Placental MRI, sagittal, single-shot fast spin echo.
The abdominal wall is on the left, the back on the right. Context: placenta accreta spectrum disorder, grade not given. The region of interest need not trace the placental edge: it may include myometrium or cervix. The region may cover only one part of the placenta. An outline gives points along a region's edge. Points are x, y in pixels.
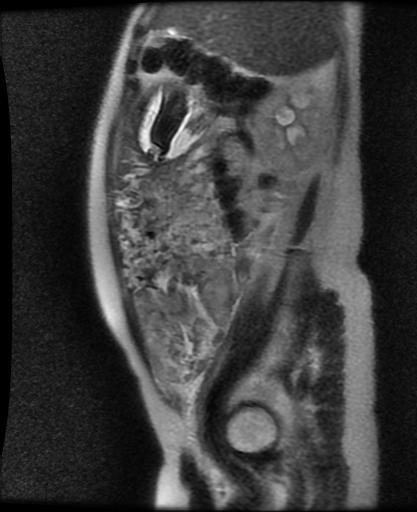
Placental region of interest: outline 194,240 221,243 232,249 236,297 227,327 212,356 197,373 179,379 158,375 143,356 130,307 129,285 136,269 146,261 153,280 168,300 181,342 193,357 202,353 216,332 216,321 198,287 181,283 171,271.
- From top to bottom the region covers roughly 25% of the picture.
- It fills about 4% of the picture.